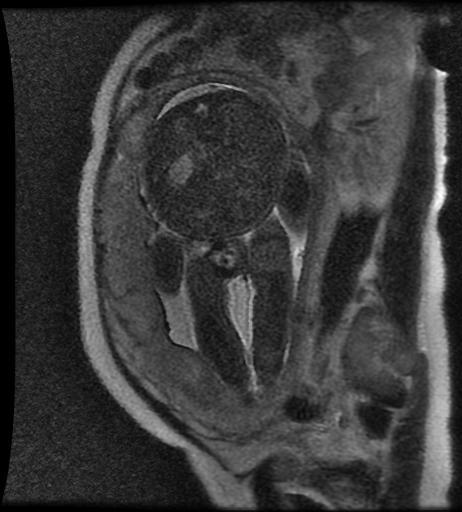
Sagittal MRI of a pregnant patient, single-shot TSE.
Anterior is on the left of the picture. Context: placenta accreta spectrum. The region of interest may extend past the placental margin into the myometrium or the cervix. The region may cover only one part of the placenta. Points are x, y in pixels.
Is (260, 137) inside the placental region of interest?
No.
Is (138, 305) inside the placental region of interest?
Yes, it lies within the region.
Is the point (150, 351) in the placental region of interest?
Yes.